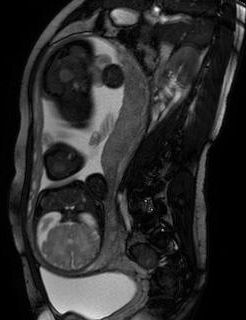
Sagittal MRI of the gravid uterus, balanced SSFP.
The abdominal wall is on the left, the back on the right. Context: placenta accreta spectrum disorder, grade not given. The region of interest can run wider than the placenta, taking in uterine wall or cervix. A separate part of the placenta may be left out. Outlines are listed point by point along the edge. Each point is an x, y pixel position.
Position of the placenta accreta region of interest: outline 121,46 132,53 147,75 148,117 139,146 127,165 115,195 123,225 122,245 115,262 92,271 104,244 105,202 108,196 108,182 101,159 124,104.
- From top to bottom the region covers roughly 70% of the picture.